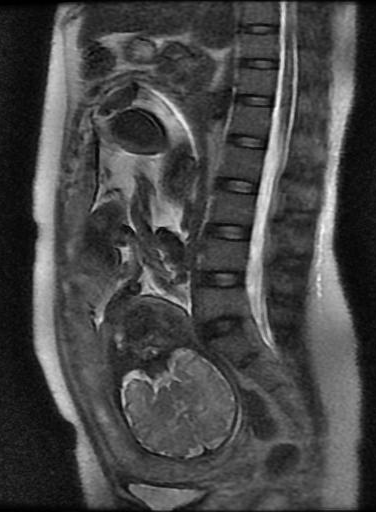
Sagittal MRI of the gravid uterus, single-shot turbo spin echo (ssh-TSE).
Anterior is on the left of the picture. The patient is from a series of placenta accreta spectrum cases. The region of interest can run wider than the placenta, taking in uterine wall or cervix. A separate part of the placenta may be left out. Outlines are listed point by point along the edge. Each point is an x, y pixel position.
- The placental region of interest takes up about 5% of the picture's area.
- It spans about 70% of the picture's height.
Position of the placental region of interest: outline (86, 115) (94, 142) (94, 158) (91, 180) (82, 197) (81, 227) (95, 268) (97, 283) (92, 326) (100, 378) (111, 407) (128, 437) (157, 458) (186, 460) (203, 456) (218, 457) (227, 455) (240, 443) (231, 463) (220, 472) (198, 480) (150, 480) (131, 470) (118, 457) (91, 406) (81, 376) (76, 344) (67, 313) (67, 244) (70, 228) (67, 160) (72, 140).